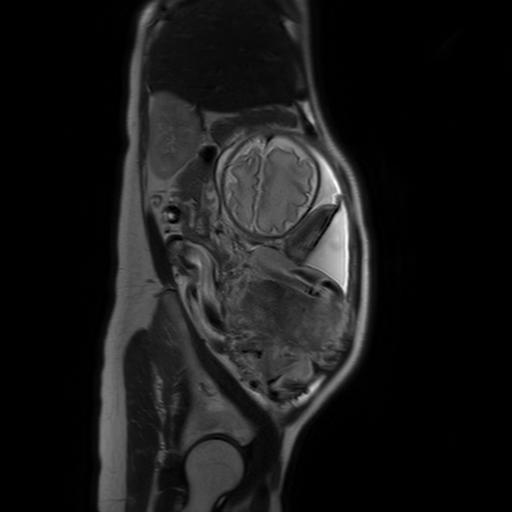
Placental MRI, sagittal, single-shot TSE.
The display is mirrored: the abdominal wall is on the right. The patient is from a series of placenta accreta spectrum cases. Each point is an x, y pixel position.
Position of the fetal brain: (251, 171).
Position of the placenta: (279, 302).
Position of the gluteal muscle: (145, 435).
Position of the hip or thigh muscle: (259, 455).